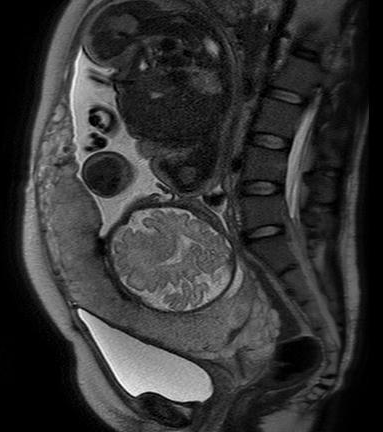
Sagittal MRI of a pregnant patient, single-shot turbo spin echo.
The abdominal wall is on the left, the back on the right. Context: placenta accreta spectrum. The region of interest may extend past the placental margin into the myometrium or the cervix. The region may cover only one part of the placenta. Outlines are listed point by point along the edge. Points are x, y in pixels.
The placental region of interest takes up about 10% of the picture's area. It spans about 55% of the picture's height.
Position of the placental region of interest: outline 65,150 97,205 95,247 104,275 129,304 158,315 191,318 236,293 246,277 240,264 247,264 280,322 274,350 251,378 221,390 206,365 190,353 126,331 82,307 62,285 47,249 39,199 50,162.